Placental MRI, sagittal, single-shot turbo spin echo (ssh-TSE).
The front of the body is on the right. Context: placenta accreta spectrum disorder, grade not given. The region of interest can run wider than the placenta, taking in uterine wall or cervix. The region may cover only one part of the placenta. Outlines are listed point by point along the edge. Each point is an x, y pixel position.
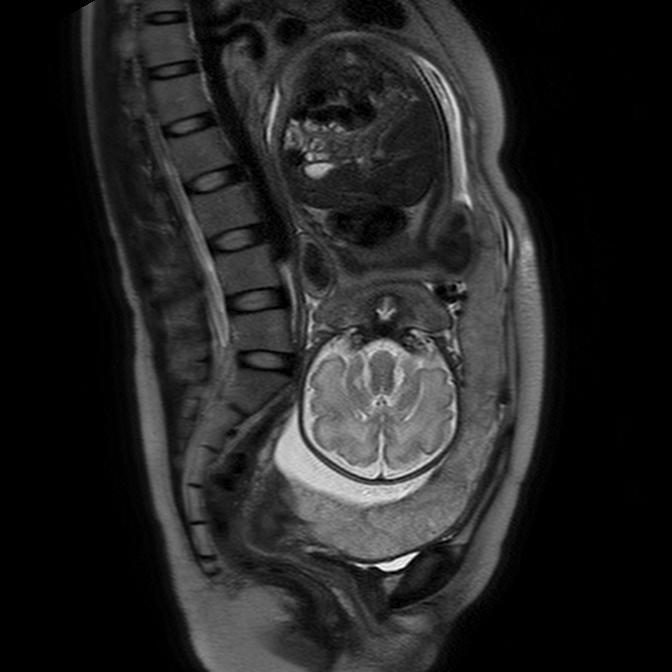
The placenta accreta region of interest takes up about 5% of the picture's area.
{"placenta accreta region of interest": "outline 478,191 481,253 461,335 466,413 447,464 403,503 376,509 340,508 294,486 270,462 261,465 244,507 244,531 260,547 308,543 353,560 393,558 455,533 472,508 496,464 508,383 505,238"}